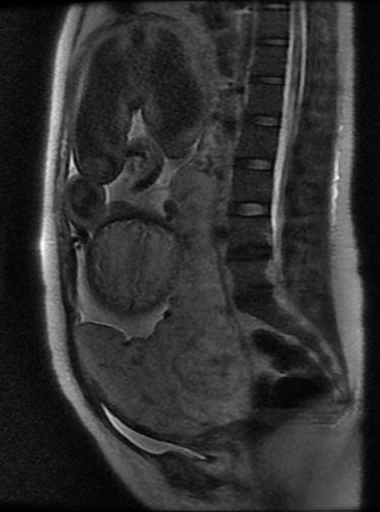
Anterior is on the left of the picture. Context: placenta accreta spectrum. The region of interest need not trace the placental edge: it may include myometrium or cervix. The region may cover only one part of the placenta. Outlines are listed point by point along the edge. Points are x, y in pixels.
Sagittal MRI of a pregnant patient, single-shot turbo spin echo.
Position of the placenta accreta region of interest: outline 213,150 222,161 213,228 251,391 245,420 231,441 200,444 132,427 117,416 101,399 74,331 78,322 104,326 133,344 155,331 180,263 171,188 194,157.
The region fills about 12% of the picture. From top to bottom the region covers roughly 55% of the picture.